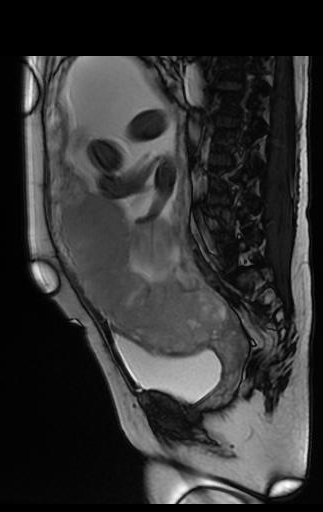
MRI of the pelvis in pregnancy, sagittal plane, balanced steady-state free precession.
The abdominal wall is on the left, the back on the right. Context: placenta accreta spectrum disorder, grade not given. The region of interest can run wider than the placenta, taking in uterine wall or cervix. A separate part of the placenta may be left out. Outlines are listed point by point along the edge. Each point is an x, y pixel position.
- The region of interest for placenta accreta fills about 11% of the picture.
- It spans about 40% of the picture's height.
Position of the region of interest for placenta accreta: outline (185, 158) (190, 182) (186, 231) (193, 259) (203, 279) (238, 314) (250, 342) (236, 366) (223, 364) (211, 349) (187, 357) (155, 356) (115, 332) (85, 293) (50, 234) (49, 214) (62, 200) (88, 193) (104, 196) (125, 214) (127, 262) (136, 276) (155, 286) (171, 275) (178, 261) (172, 210).